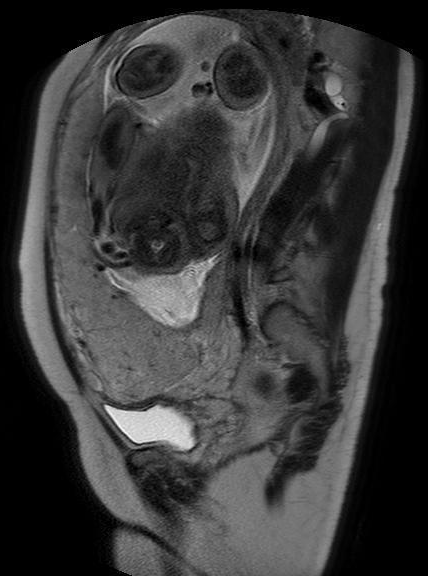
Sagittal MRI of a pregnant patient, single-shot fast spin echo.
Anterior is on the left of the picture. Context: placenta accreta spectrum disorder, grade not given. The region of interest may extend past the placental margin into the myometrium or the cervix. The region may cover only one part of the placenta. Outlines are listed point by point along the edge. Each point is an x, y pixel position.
{"region of interest for placenta accreta": "outline 95,71 103,96 87,142 87,214 101,271 116,291 158,325 180,330 195,320 230,247 238,336 233,370 197,400 116,403 96,394 70,360 56,315 48,264 52,141 69,96"}
The region takes up about 10% of the picture's area.